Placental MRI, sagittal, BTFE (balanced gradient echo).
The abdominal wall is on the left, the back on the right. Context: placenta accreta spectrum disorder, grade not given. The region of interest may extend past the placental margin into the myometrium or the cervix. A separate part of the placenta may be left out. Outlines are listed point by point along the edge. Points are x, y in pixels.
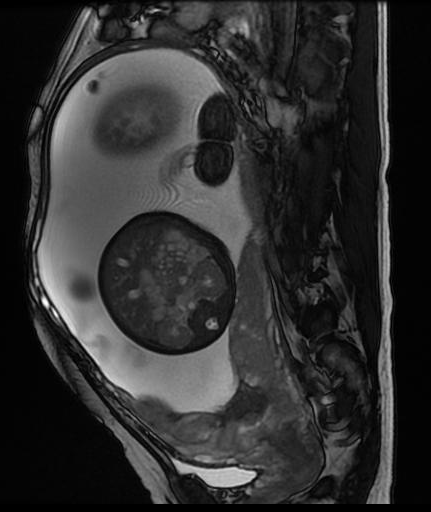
Position of the placental region of interest: outline 259,226 274,306 321,445 322,464 306,480 284,483 254,469 207,469 181,461 111,385 159,400 176,413 222,412 239,384 231,322 244,251.
Measurements: The region is at most about 35% as thick as it is long.